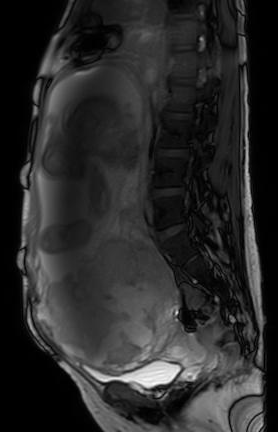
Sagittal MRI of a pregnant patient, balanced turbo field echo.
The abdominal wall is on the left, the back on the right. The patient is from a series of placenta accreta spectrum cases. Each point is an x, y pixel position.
Maternal vertebral body: (183, 64) and (168, 173).
Fetal trunk: (120, 134).
Fetal limb: (74, 232).
Placenta: (87, 301).